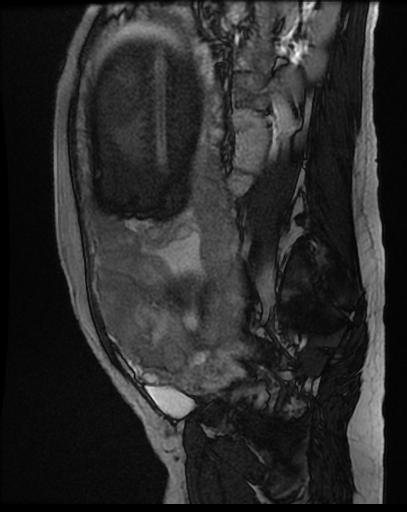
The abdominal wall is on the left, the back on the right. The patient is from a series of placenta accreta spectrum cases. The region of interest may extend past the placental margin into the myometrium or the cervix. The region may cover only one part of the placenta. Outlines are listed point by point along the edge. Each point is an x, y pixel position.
Placental MRI, sagittal, balanced turbo field echo.
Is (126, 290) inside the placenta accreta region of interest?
Yes, it is inside.
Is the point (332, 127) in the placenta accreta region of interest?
No.
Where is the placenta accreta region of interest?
Placenta accreta region of interest: outline 200,148 222,166 238,231 242,337 232,358 241,372 219,389 191,394 141,382 106,338 89,275 88,208 119,221 138,237 142,251 164,261 163,288 190,333 206,279 196,211.